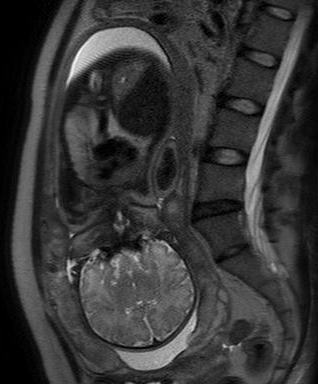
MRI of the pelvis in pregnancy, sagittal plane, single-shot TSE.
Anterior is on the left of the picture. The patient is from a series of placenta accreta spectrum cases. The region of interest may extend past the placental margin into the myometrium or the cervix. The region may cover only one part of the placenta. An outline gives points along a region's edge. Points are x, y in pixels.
The placenta accreta region of interest takes up about 6% of the picture's area. From top to bottom the region covers roughly 50% of the picture.
Placenta accreta region of interest: outline 178,192 185,203 188,225 223,285 229,305 223,336 212,356 186,374 173,377 93,374 83,364 51,300 62,271 85,329 133,370 153,372 163,369 185,349 195,331 200,306 198,284 181,244 162,213 170,197.